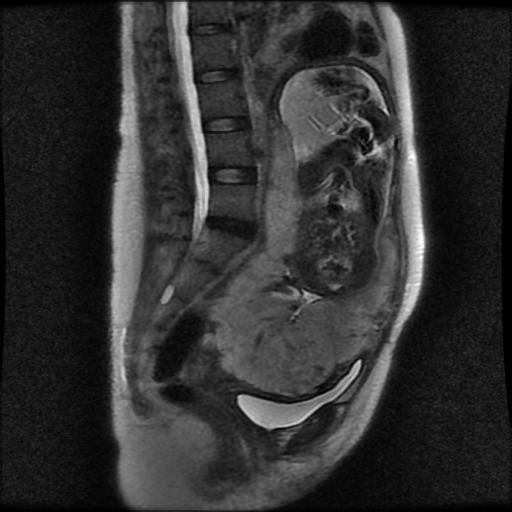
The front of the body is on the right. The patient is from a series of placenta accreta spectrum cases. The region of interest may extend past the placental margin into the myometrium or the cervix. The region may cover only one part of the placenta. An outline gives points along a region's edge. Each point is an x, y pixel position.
Sagittal MRI of a pregnant patient, single-shot turbo spin echo (ssh-TSE).
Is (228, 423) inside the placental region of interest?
No, it lies outside the region.
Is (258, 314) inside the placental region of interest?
Yes.
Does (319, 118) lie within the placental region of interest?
No, it lies outside the region.
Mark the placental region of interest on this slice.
Placental region of interest: outline 268,109 258,244 211,303 205,365 210,384 298,398 333,383 380,328 400,271 396,207 380,232 383,261 371,286 301,308 283,271 302,196 291,140.